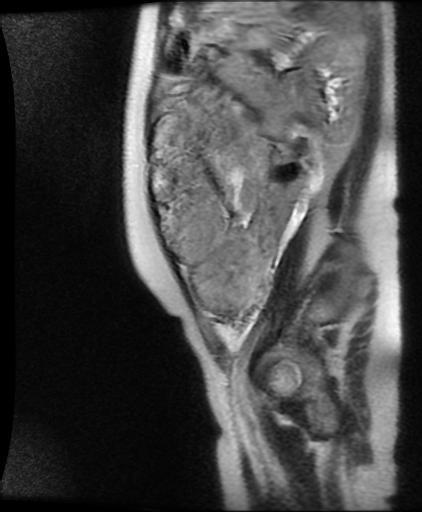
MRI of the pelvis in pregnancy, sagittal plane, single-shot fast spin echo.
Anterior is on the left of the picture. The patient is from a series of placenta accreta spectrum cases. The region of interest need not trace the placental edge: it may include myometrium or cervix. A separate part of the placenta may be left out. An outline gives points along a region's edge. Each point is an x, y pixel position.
The placental region of interest spans about 45% of the picture's height.
Placental region of interest: outline 210,89 229,93 259,135 291,208 278,231 260,303 233,322 207,313 188,265 171,252 149,182 155,127 162,112 178,106 237,228 255,221 257,210 243,199 248,171 218,164 204,136 197,99.